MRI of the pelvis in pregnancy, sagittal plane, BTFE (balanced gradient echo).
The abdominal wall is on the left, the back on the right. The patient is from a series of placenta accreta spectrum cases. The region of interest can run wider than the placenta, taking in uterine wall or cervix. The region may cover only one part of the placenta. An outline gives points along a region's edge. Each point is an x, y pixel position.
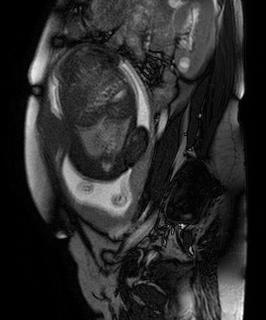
- The placental region of interest takes up about 2% of the picture's area.
- It is at most about 20% as thick as it is long.
Position of the placental region of interest: outline 150,144 154,148 154,153 135,211 123,236 119,240 110,238 94,228 74,211 67,202 67,192 75,200 85,205 97,207 114,217 123,217 132,202 130,178 134,166.